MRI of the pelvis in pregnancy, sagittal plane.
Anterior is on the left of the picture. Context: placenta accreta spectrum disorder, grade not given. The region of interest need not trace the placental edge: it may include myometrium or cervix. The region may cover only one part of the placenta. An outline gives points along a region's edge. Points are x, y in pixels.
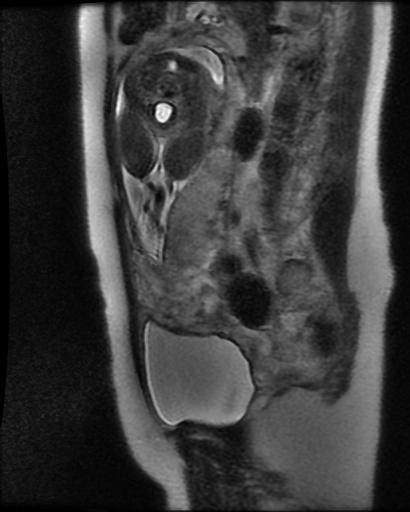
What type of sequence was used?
Single-shot fast spin echo.
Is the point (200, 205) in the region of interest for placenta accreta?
Yes, it lies within the region.
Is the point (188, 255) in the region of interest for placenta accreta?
Yes.
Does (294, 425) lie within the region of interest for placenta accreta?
No.
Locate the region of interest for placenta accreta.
Region of interest for placenta accreta: outline 224,58 230,59 239,75 243,98 233,132 219,277 226,311 215,329 205,334 183,332 158,319 166,277 164,250 171,208 214,150 226,100.